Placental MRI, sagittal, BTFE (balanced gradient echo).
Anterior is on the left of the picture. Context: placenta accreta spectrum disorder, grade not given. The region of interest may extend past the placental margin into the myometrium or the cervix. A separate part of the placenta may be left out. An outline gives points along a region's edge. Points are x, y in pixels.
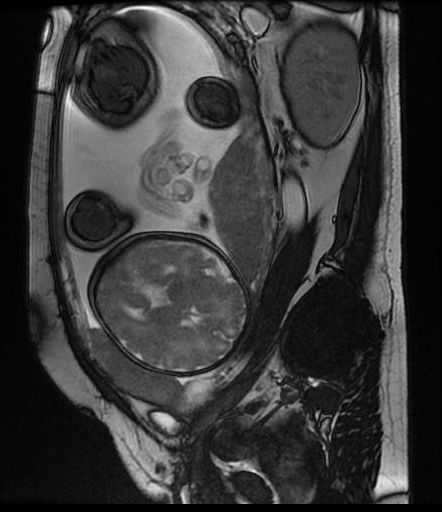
- The placental region of interest takes up about 6% of the picture's area.
- It spans about 60% of the picture's height.
Position of the placental region of interest: outline 249,119 264,125 273,160 279,231 245,347 227,379 185,414 134,397 108,378 92,329 130,361 187,384 210,375 231,358 246,329 246,293 234,256 211,212 209,186.